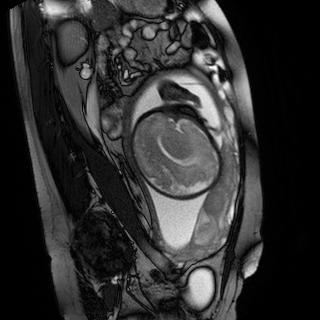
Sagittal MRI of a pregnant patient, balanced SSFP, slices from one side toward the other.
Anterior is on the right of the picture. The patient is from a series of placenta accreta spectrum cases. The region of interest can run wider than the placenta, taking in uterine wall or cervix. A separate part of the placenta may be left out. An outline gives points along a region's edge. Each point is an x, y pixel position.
Image 1: region of interest for placenta accreta, outline 226,138 222,176 202,207 189,243 180,250 165,242 164,254 169,261 203,259 227,240 239,185 239,158 236,147.
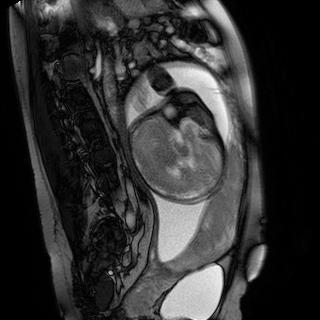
Image 2: region of interest, outline 232,135 228,176 208,204 194,240 178,256 163,263 156,256 152,239 147,264 126,295 127,305 145,307 155,302 184,274 221,258 233,243 244,173 243,153.
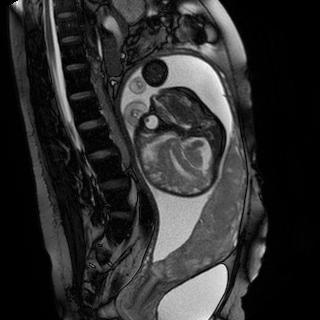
Image 3: region of interest, outline 235,129 223,177 205,203 193,234 165,259 152,263 144,260 121,289 115,304 127,314 142,314 167,288 225,260 235,246 246,189 244,146.
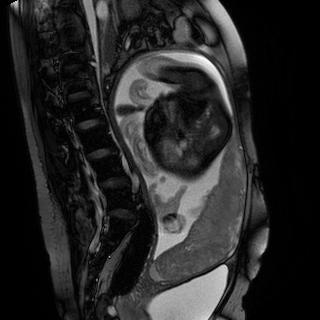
Image 4: region of interest, outline 236,139 231,140 220,180 187,238 152,263 149,272 155,279 188,278 233,254 241,234 246,194 245,162.
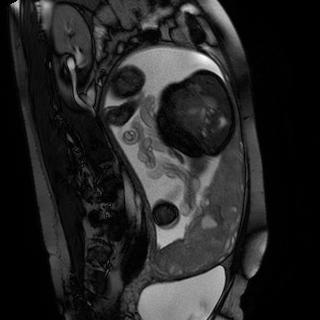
Image 5: region of interest, outline 238,136 215,174 210,187 211,204 190,222 184,240 155,251 154,274 165,279 191,276 222,261 234,247 245,195 244,154.
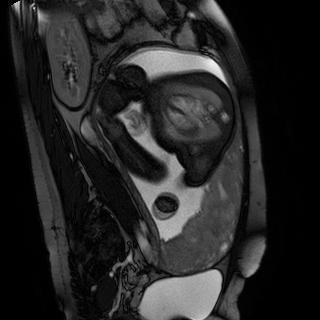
Image 6: region of interest, outline 239,133 212,180 201,212 178,236 162,240 159,261 168,272 202,271 224,257 242,207 245,150.
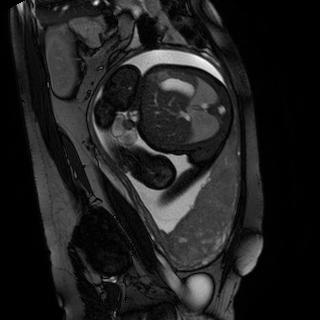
Image 7: region of interest, outline 237,126 234,126 212,178 201,190 194,208 184,216 171,234 164,235 153,229 162,250 177,270 187,271 204,266 222,249 234,226 240,194 241,139.
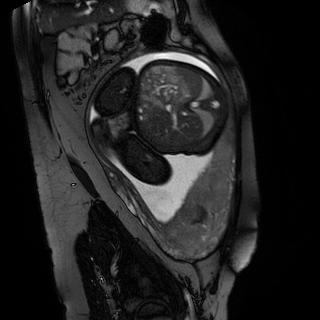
Image 8: region of interest, outline 234,120 215,149 211,164 171,218 159,223 138,212 162,252 179,261 200,260 209,254 225,230 234,192.
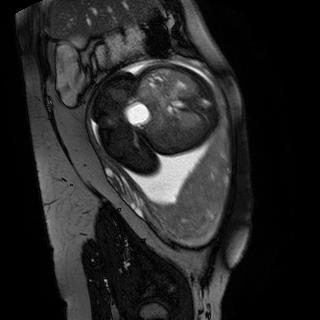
Image 9: region of interest, outline 227,123 184,182 175,203 144,200 147,218 165,242 199,249 215,236 226,206 231,169 232,143.
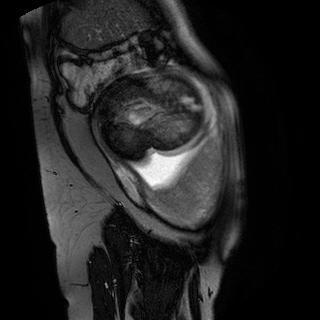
Image 10: region of interest, outline 217,135 197,154 174,188 152,192 146,184 142,189 148,205 162,221 188,229 201,226 214,207 223,158 223,139.
The region is largest on image 3.